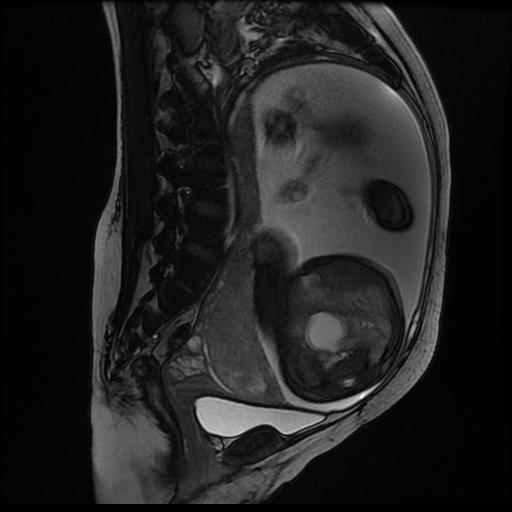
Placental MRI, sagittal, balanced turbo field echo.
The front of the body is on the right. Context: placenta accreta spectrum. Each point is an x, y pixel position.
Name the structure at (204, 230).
Maternal vertebral body.
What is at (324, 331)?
Fetal trunk.
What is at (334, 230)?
Amniotic fluid.
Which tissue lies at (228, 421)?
Maternal bladder.
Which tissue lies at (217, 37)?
Maternal bowel.